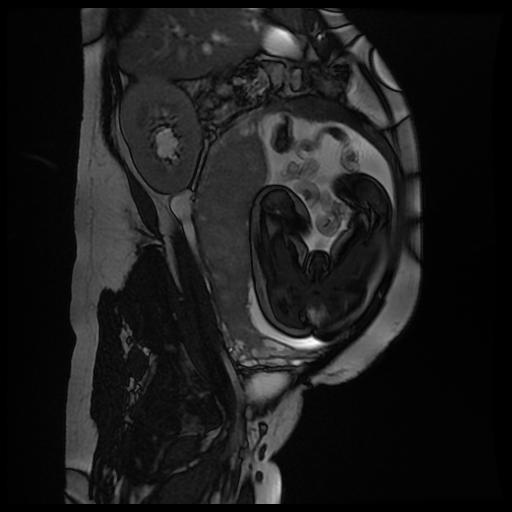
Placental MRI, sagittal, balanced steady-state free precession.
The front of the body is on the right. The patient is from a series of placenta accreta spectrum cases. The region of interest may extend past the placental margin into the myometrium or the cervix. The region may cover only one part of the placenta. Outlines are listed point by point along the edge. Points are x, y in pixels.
Measurements: From top to bottom the placenta accreta region of interest covers roughly 50% of the picture. It fills about 5% of the picture.
Placenta accreta region of interest: outline 255,106 233,117 208,148 194,192 194,239 223,332 240,361 257,367 299,366 313,353 275,341 258,330 249,303 245,220 253,193 267,175 255,126.